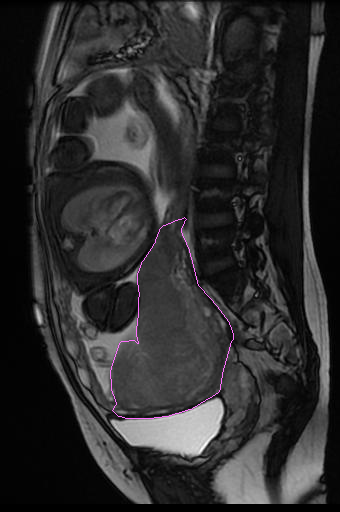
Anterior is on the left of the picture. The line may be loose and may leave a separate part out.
Sagittal MRI of a pregnant patient, BTFE (balanced gradient echo), with an outline drawn in.
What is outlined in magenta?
The placental region of interest. At its thickest the region measures about 45% of its long extent.